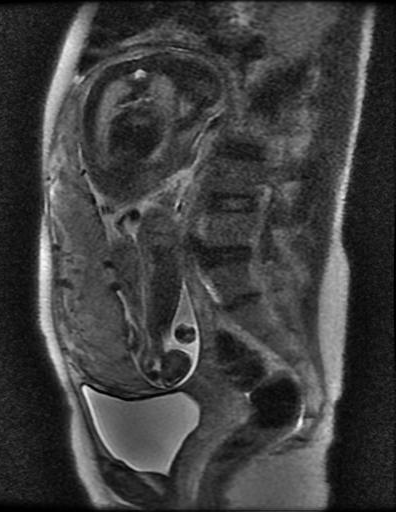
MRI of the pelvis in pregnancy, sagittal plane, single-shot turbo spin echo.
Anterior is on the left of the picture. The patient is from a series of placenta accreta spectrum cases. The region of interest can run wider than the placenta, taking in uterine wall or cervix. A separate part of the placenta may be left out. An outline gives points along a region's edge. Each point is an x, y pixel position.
Measurements: From top to bottom the region of interest for placenta accreta covers roughly 65% of the picture.
Region of interest for placenta accreta: outline 73,93 79,108 75,145 104,234 111,281 123,309 127,347 134,363 150,384 164,391 187,383 205,357 240,390 242,416 230,418 215,412 180,390 135,399 122,397 89,377 68,353 56,329 46,180 58,121.